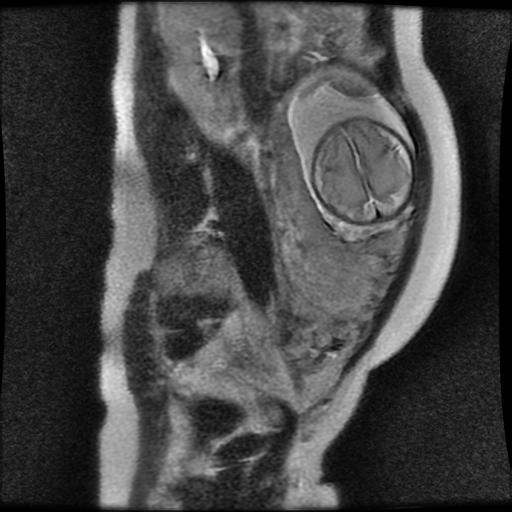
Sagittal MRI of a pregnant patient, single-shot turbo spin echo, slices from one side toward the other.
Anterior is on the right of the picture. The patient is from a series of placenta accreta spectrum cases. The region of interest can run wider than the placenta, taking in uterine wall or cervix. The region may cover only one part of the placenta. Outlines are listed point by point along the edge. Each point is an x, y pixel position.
Image 1: placenta accreta region of interest, outline 280,109 269,129 263,163 265,192 275,222 275,298 282,340 300,349 352,348 389,292 400,228 353,242 334,237 308,197.
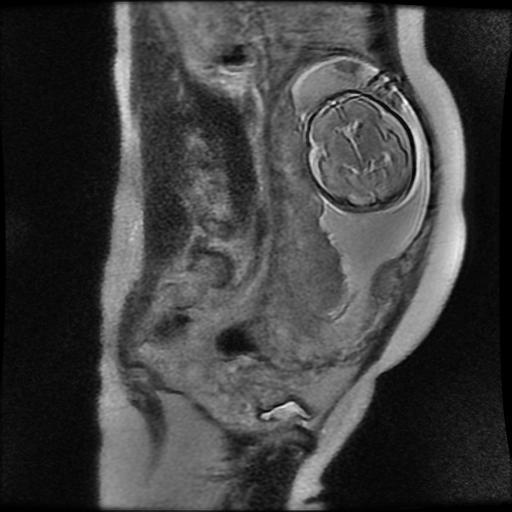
Image 2: region of interest, outline 279,90 265,128 272,247 259,339 280,366 323,365 351,358 376,339 415,261 410,253 393,254 348,310 322,318 337,302 341,273 321,234 320,202 301,165 288,95.
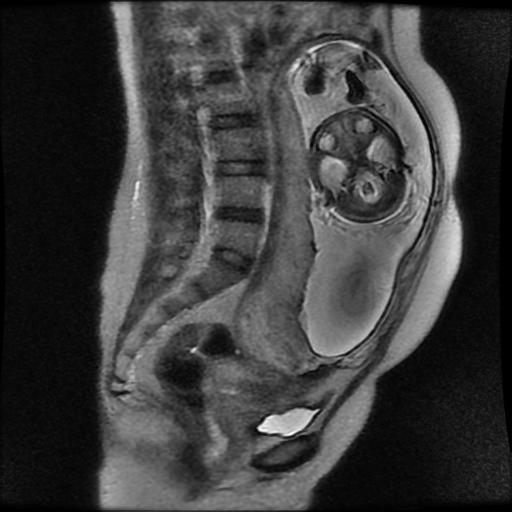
Image 3: region of interest, outline 280,73 273,96 280,155 272,226 268,244 244,286 238,314 237,340 257,366 220,366 220,391 231,406 256,407 285,399 328,370 368,354 396,313 409,283 409,257 379,327 361,347 342,358 322,360 302,339 294,312 307,281 310,228 299,136.
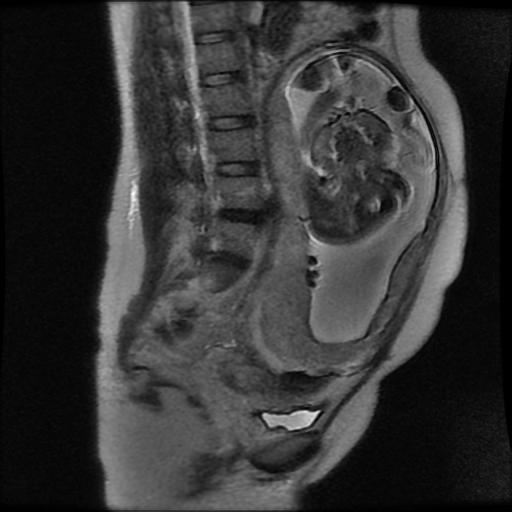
Image 4: region of interest, outline 283,90 273,93 268,107 268,143 277,194 275,235 240,308 235,323 237,348 225,354 221,369 243,389 265,392 308,389 335,375 361,369 387,336 422,253 421,235 399,260 388,284 386,303 363,335 355,341 330,345 311,341 304,282 306,231 300,205 300,149.
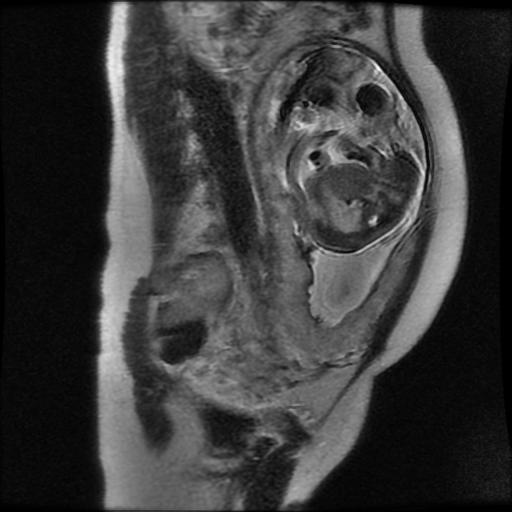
Image 5: region of interest, outline 271,71 249,114 249,157 261,188 265,304 272,334 276,343 292,357 346,363 358,354 366,341 413,251 417,225 408,234 395,262 365,306 335,324 323,326 312,312 307,292 310,268 298,246 272,168 267,132.
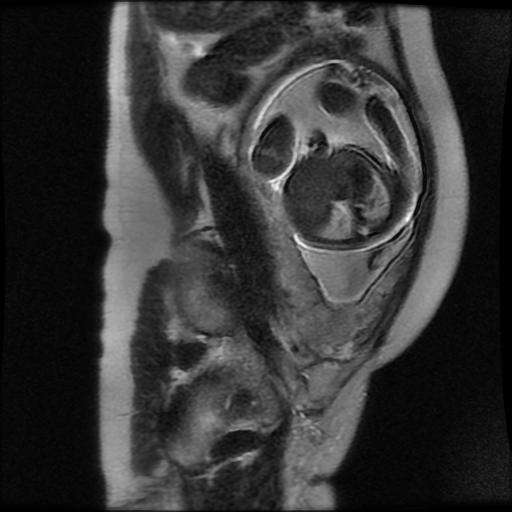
Image 6: region of interest, outline 240,154 242,179 265,236 280,313 296,359 344,359 384,313 407,263 412,239 359,302 333,306 301,264 289,221 277,198 265,181 253,176.